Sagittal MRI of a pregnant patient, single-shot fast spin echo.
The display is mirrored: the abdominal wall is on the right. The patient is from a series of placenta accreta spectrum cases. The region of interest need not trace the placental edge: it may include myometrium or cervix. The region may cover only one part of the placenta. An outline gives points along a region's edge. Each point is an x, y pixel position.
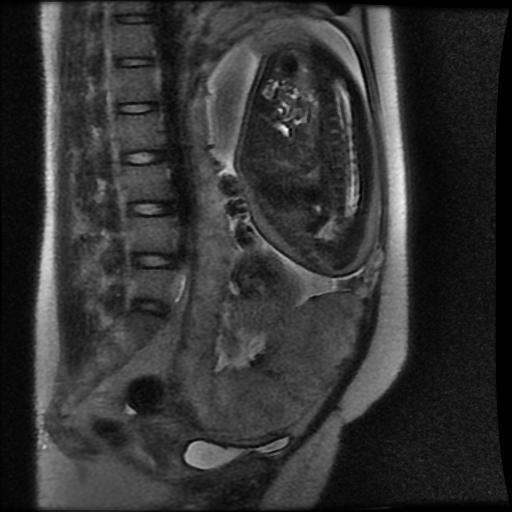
Placental region of interest: outline 201,95 186,112 184,144 196,188 190,304 162,412 139,420 154,453 185,440 254,446 281,436 348,356 366,301 360,279 349,289 318,296 271,327 265,346 244,363 216,372 222,292 234,254 217,172 203,141.
From top to bottom the region covers roughly 70% of the picture. It fills about 10% of the picture.